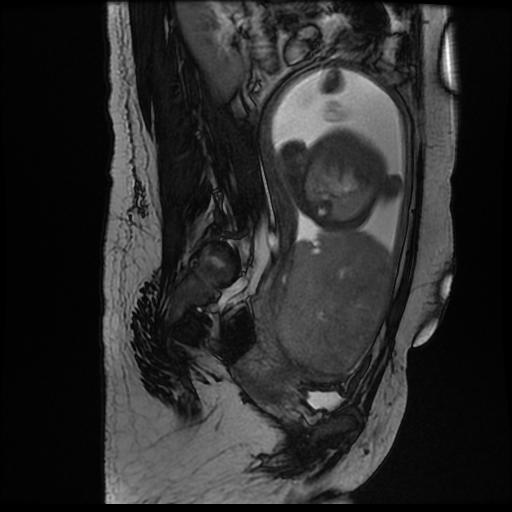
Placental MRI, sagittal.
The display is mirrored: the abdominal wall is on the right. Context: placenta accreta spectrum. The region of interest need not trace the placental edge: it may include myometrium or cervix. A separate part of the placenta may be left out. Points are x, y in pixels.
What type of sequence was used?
Balanced SSFP.
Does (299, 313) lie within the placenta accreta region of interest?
Yes.
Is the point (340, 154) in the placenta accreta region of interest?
No.
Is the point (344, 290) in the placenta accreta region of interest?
Yes, it is inside.